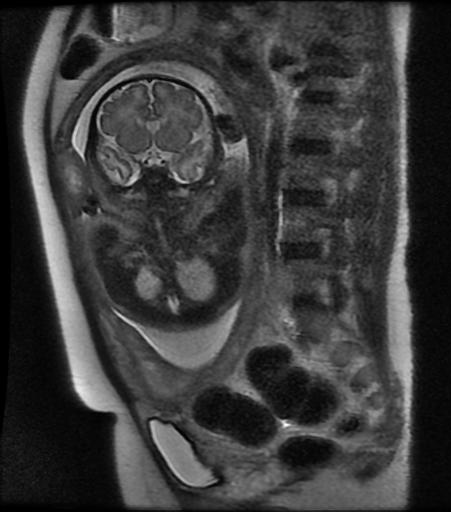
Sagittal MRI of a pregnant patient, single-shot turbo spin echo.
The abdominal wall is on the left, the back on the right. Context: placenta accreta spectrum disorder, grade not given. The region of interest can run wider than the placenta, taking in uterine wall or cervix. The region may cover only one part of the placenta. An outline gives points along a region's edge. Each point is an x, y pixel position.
- From top to bottom the placenta accreta region of interest covers roughly 55% of the picture.
Placenta accreta region of interest: outline 57,132 64,137 80,162 84,175 79,197 79,242 89,282 99,300 173,367 201,371 191,393 179,408 162,405 137,389 126,378 105,337 93,293 76,254 67,212 56,181.